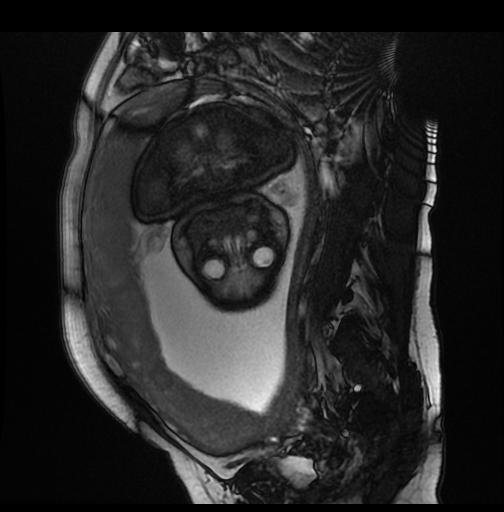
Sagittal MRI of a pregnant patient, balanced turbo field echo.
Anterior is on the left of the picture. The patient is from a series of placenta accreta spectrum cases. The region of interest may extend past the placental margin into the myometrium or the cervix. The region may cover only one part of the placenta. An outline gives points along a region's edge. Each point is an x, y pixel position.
Position of the placenta accreta region of interest: outline 102,135 142,137 134,175 134,251 161,358 182,382 211,399 269,418 253,443 206,452 173,433 92,332 82,213.
- From top to bottom the region covers roughly 60% of the picture.
- It takes up about 7% of the picture's area.